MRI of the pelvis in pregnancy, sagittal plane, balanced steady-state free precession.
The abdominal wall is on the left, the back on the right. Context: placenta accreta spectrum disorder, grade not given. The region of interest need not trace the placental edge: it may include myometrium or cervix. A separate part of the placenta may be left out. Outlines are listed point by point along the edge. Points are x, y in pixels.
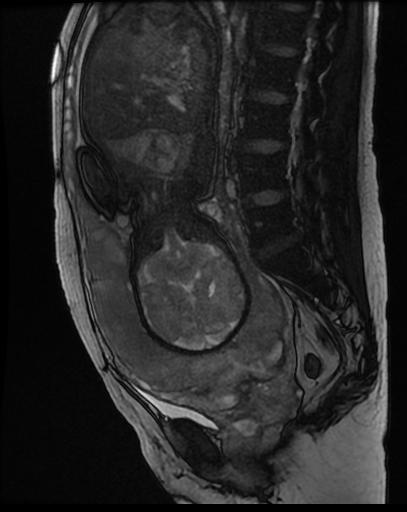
- From top to bottom the placental region of interest covers roughly 45% of the picture.
Placental region of interest: outline 76,197 124,243 132,302 151,338 178,354 204,355 238,340 251,314 248,279 223,197 230,202 259,268 296,301 291,341 297,404 264,433 246,434 219,416 140,390 112,358 86,289.